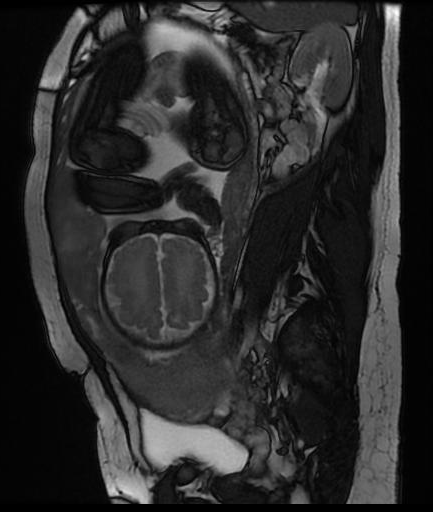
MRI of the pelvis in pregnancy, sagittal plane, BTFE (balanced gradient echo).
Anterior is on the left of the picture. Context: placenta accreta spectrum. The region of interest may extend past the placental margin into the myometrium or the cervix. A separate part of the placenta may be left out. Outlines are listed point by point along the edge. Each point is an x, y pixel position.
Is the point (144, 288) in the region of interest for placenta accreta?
No, it lies outside the region.
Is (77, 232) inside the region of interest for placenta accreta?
Yes.
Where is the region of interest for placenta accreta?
Region of interest for placenta accreta: outline (249, 154) (251, 179) (225, 317) (227, 384) (202, 415) (192, 422) (179, 422) (135, 398) (74, 312) (58, 248) (47, 227) (46, 197) (57, 173) (69, 165) (74, 192) (98, 217) (101, 227) (94, 305) (107, 330) (141, 357) (158, 360) (195, 340) (216, 309) (226, 259) (222, 186).